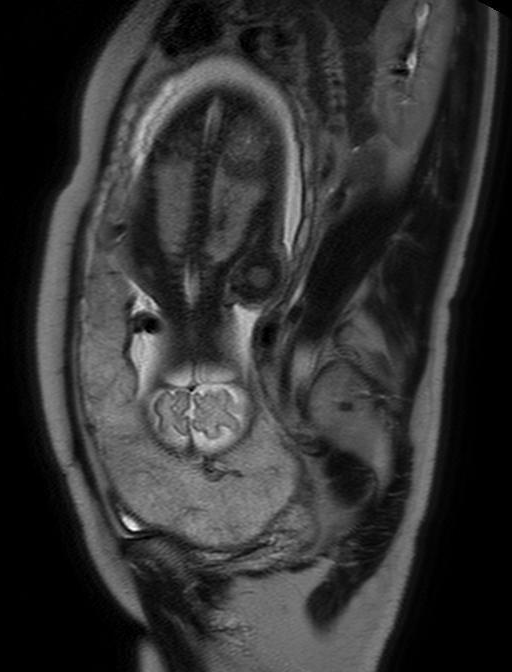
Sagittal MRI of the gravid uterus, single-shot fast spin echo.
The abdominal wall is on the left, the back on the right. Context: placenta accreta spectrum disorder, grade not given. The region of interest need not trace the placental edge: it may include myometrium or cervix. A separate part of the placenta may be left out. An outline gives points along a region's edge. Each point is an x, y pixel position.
Placenta accreta region of interest: outline 118,170 111,236 128,296 124,345 139,410 157,447 190,464 226,461 248,442 261,403 276,431 306,461 315,492 313,536 295,545 192,548 130,513 108,485 88,440 77,312 98,200.
- The region takes up about 9% of the picture's area.